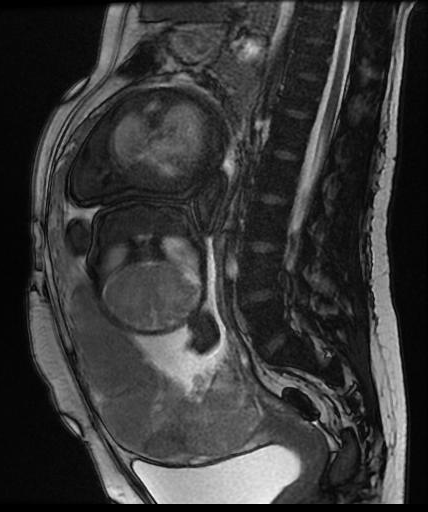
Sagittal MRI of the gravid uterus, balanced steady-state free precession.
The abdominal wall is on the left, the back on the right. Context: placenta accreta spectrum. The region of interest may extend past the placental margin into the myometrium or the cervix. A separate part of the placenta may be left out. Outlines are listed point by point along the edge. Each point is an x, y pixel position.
- The placenta accreta region of interest spans about 35% of the picture's height.
Placenta accreta region of interest: outline (81, 284) (92, 307) (163, 376) (177, 402) (203, 402) (218, 343) (238, 331) (254, 373) (319, 433) (318, 450) (302, 458) (274, 441) (190, 465) (126, 449) (97, 410) (78, 367) (67, 316) (70, 296).